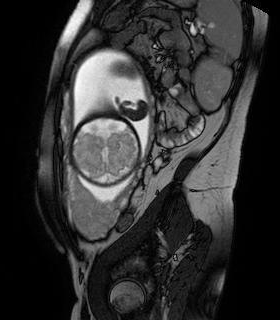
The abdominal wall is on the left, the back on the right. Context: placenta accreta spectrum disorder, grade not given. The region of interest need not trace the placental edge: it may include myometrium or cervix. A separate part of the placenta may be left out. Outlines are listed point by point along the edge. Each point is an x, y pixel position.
Placental MRI, sagittal, balanced steady-state free precession, slices from one side toward the other.
Image 1: placental region of interest, outline 70,167 80,186 101,203 114,199 136,177 126,208 104,239 88,240 72,225 65,198 65,174.
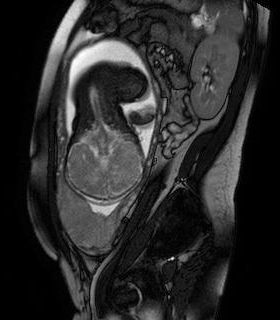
Image 2: region of interest, outline 60,163 67,188 88,204 92,213 108,217 120,204 132,202 120,218 110,247 100,254 79,248 57,214 55,187.
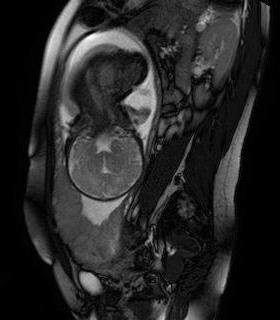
Image 3: region of interest, outline 60,160 65,167 69,185 78,193 79,214 85,221 91,225 102,225 124,204 121,248 129,268 114,275 85,268 60,240 52,203 52,186.
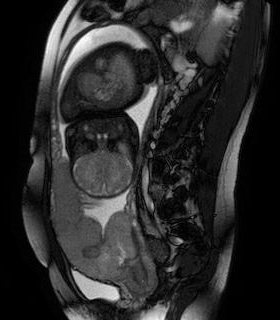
Image 4: region of interest, outline 61,159 77,194 78,214 96,221 101,240 111,216 133,211 145,252 153,264 151,290 128,295 119,283 97,280 75,269 62,251 52,226 49,202 54,161.
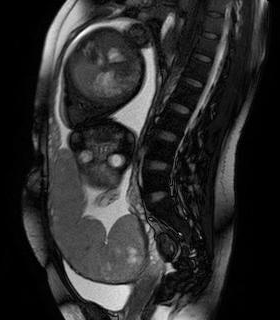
Image 5: region of interest, outline 57,148 66,149 72,156 84,190 84,208 77,219 98,220 105,244 118,218 133,214 129,192 139,195 164,265 161,273 120,283 91,279 73,270 55,243 48,221 47,167 49,155.
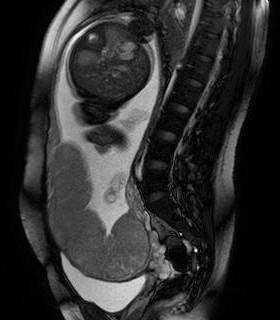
Image 6: region of interest, outline 64,144 74,144 81,156 91,186 81,207 97,218 103,237 113,234 120,217 143,207 162,245 170,275 160,277 148,270 126,279 99,279 81,272 60,252 47,217 45,185 52,155.
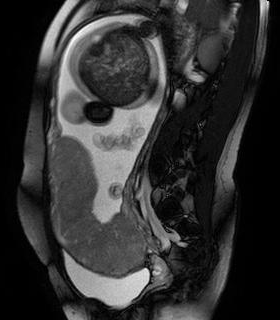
Image 7: region of interest, outline 61,136 79,143 90,157 95,180 90,212 96,219 101,224 109,223 122,212 125,201 143,218 153,243 145,266 120,277 103,274 76,261 56,236 47,149 52,139.
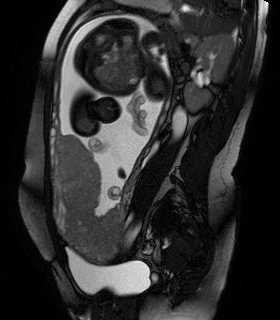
Image 8: region of interest, outline 66,135 74,136 97,164 95,216 99,219 117,206 124,208 122,242 107,262 94,263 75,251 54,223 50,147 56,137.
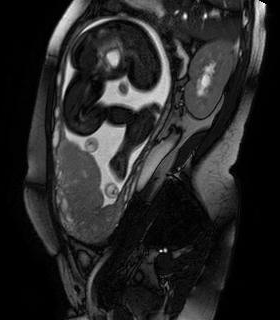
Image 9: region of interest, outline 63,140 93,159 100,174 97,189 102,208 116,202 124,188 122,210 113,231 94,245 77,240 61,224 54,158.
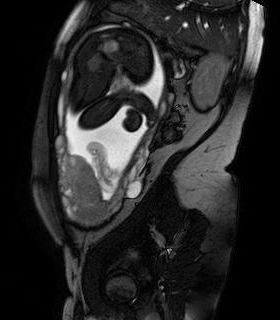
Image 10: region of interest, outline 72,156 85,160 98,183 101,200 110,202 125,177 121,204 101,225 91,227 69,219 60,204 55,183 61,160.